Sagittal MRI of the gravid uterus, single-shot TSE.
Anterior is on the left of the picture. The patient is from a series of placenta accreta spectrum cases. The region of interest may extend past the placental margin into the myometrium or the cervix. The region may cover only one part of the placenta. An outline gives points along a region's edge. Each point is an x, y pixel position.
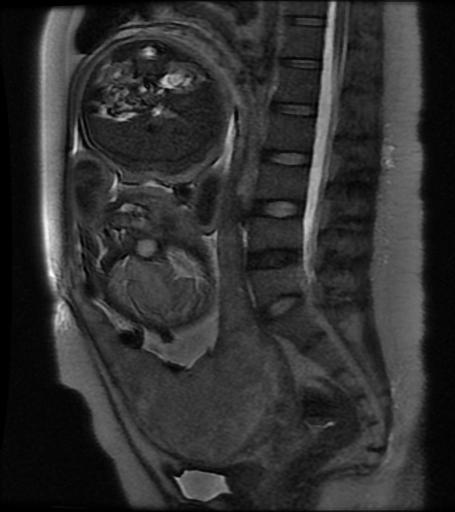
{"placental region of interest": "outline (228, 188) (236, 192) (254, 322) (288, 365) (309, 439) (291, 467) (209, 467) (160, 450) (127, 406) (73, 299) (73, 286) (100, 311) (117, 340) (177, 372) (213, 354) (220, 340) (218, 243)"}
The region takes up about 10% of the picture's area. It spans about 55% of the picture's height.